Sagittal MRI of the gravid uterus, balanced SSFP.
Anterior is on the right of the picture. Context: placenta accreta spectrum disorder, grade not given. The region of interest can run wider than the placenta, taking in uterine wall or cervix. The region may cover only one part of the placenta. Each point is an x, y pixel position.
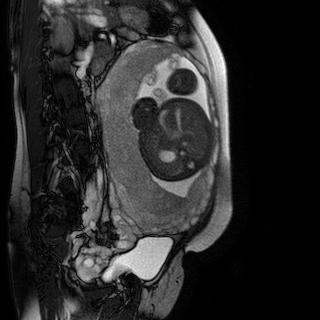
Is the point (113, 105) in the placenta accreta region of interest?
Yes, it is inside.
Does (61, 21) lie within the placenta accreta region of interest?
No.
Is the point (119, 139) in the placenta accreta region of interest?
Yes, it lies within the region.